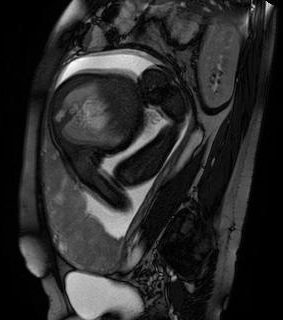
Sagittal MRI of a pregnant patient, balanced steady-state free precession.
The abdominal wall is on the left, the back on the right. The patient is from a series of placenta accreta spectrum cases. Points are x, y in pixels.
Maternal bowel: (75, 35).
Amniotic fluid: (134, 63) and (156, 123).
Fetal trunk: (118, 92) and (92, 116).
Fetal limb: (162, 93) and (151, 167).
Iliopsoas muscle: (176, 188).
Placenta: (78, 246).